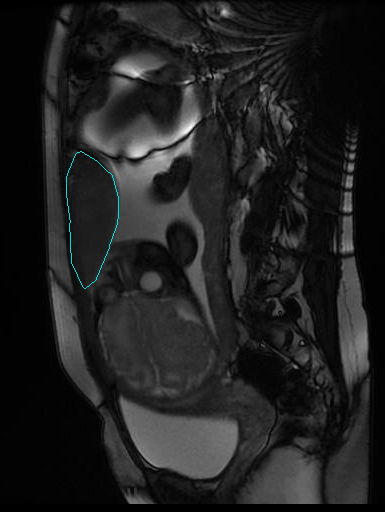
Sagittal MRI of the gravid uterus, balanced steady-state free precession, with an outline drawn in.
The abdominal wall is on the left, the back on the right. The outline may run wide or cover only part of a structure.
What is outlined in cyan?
The placenta accreta region of interest. It fills about 2% of the picture.